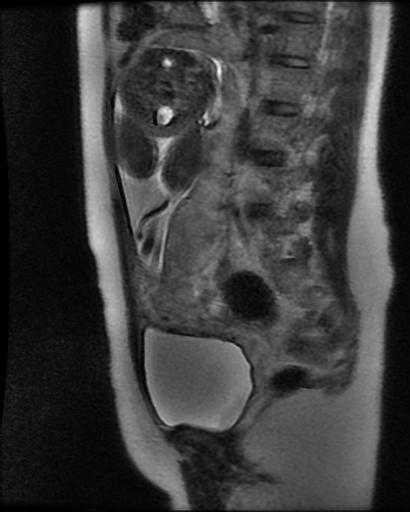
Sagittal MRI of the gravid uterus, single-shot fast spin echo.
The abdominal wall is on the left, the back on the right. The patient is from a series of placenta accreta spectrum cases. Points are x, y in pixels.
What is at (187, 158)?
Fetal limb.
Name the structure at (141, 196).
Amniotic fluid.
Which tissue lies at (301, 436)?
Subcutaneous fat.
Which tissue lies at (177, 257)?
Placenta.
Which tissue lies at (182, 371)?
Maternal bladder.